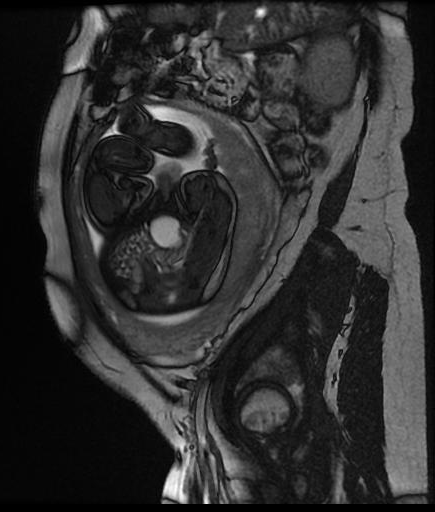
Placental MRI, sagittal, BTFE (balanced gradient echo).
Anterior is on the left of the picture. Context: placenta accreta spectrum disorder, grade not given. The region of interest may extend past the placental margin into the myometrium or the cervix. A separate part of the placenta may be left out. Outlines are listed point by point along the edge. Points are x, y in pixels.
The placental region of interest fills about 5% of the picture. From top to bottom the region covers roughly 50% of the picture.
{"placental region of interest": "outline 218,112 251,133 278,182 282,198 273,236 237,313 204,355 174,367 148,362 116,342 109,318 118,312 134,322 177,326 198,317 220,292 233,257 241,206 210,125 210,114"}